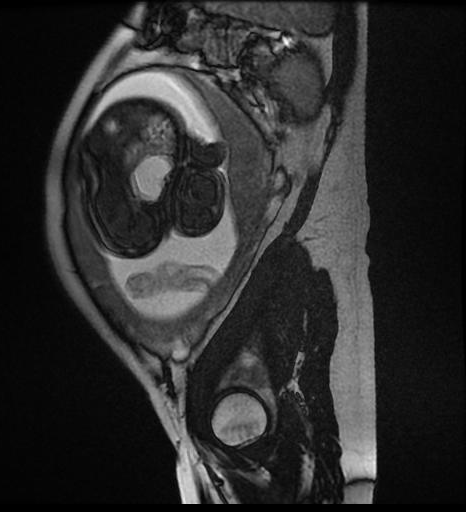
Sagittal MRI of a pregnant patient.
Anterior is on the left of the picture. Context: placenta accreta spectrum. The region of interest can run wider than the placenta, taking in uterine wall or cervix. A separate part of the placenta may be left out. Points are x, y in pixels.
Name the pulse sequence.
Balanced steady-state free precession.
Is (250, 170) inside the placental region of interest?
Yes.
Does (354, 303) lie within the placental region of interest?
No.